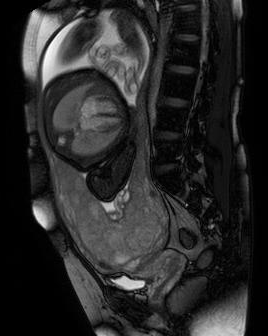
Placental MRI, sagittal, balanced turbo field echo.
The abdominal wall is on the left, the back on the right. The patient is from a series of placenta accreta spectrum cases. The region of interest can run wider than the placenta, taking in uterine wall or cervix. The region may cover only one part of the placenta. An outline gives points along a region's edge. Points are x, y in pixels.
- The region of interest for placenta accreta fills about 11% of the picture.
Region of interest for placenta accreta: outline (146, 81) (150, 173) (168, 214) (162, 248) (177, 251) (186, 261) (183, 274) (168, 283) (121, 272) (98, 275) (81, 253) (56, 202) (49, 160) (49, 152) (74, 169) (111, 220) (120, 218) (131, 197) (140, 125) (138, 95).